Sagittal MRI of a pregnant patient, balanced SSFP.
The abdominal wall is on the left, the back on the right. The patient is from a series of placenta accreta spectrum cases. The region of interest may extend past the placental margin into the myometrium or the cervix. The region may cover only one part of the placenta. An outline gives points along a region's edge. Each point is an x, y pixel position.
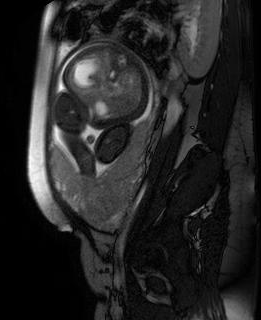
From top to bottom the placental region of interest covers roughly 35% of the picture. It takes up about 6% of the picture's area.
Placental region of interest: outline 147,120 154,121 144,155 145,171 139,188 126,209 122,222 113,231 101,229 77,213 51,180 52,143 59,148 75,174 92,179 99,177 119,160 138,128.